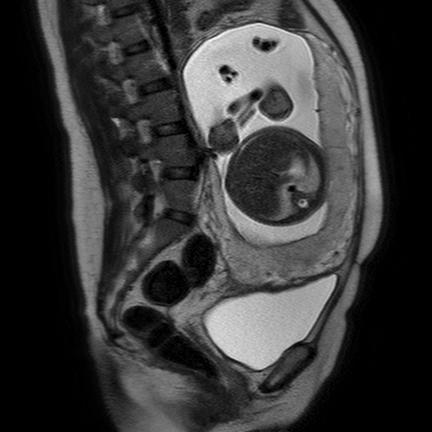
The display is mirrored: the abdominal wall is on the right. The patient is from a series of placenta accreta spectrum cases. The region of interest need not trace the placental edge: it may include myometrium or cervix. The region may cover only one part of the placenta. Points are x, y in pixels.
Sagittal MRI of a pregnant patient, single-shot TSE.
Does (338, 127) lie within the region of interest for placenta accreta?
Yes.
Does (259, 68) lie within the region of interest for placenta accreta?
No, it is outside.
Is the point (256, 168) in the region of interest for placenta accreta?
No.